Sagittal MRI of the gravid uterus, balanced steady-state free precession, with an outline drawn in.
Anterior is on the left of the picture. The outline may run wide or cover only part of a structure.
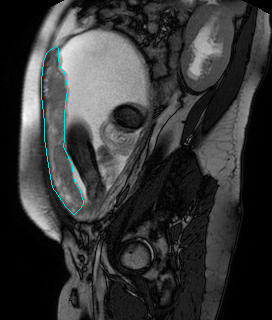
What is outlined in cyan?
The placental region of interest. From top to bottom the region covers roughly 50% of the picture.